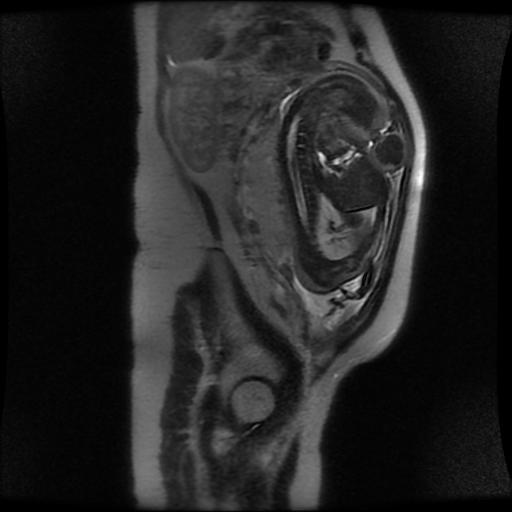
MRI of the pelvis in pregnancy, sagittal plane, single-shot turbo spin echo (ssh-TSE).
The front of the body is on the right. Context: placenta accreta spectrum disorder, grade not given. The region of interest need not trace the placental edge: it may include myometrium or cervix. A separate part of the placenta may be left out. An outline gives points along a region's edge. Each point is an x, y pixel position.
Region of interest for placenta accreta: outline (266, 105) (243, 138) (236, 190) (255, 247) (292, 283) (292, 231) (276, 174) (280, 120).
Measurements: The region takes up about 2% of the picture's area. It is at most about 25% as thick as it is long.